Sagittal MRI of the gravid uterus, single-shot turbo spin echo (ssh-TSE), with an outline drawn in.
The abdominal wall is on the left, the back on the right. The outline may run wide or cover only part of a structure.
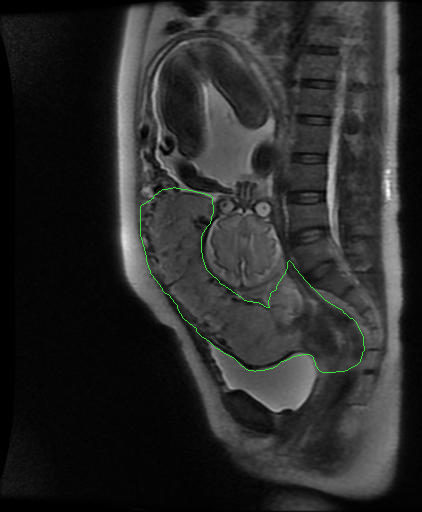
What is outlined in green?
The placental region of interest. From top to bottom the region covers roughly 35% of the picture.